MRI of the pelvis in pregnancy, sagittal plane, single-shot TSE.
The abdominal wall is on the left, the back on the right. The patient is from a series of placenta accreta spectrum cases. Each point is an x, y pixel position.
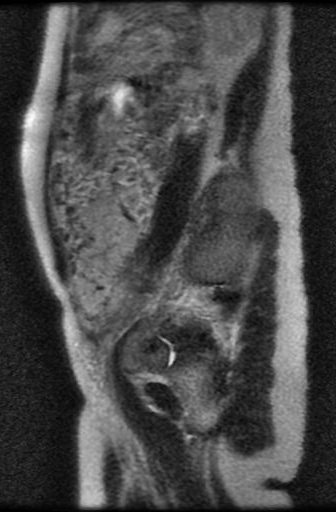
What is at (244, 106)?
Paraspinal muscle.
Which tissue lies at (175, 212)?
Iliopsoas muscle.
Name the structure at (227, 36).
Maternal kidney.
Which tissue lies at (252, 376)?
Gluteal muscle.
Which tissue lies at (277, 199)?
Subcutaneous fat.